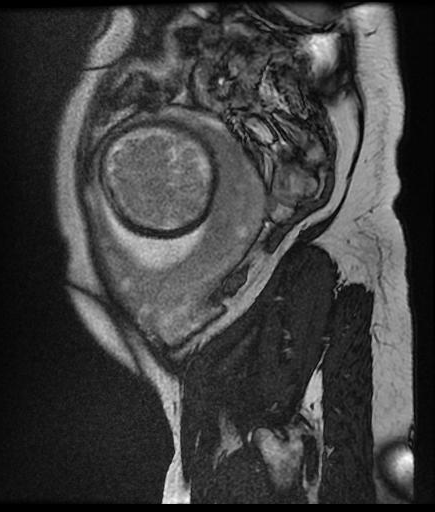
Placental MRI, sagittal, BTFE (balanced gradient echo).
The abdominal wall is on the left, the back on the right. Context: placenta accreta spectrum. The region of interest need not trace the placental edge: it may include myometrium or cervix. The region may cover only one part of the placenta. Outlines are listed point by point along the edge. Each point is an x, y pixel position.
The region of interest for placenta accreta spans about 45% of the picture's height. It takes up about 7% of the picture's area.
Region of interest for placenta accreta: outline 167,107 207,111 224,121 256,170 264,191 262,220 252,243 210,296 222,311 176,346 156,343 138,330 117,300 100,266 85,200 91,183 111,242 125,263 142,275 157,274 194,259 216,207 222,166 213,143 190,123 163,118 130,121 129,116 137,112.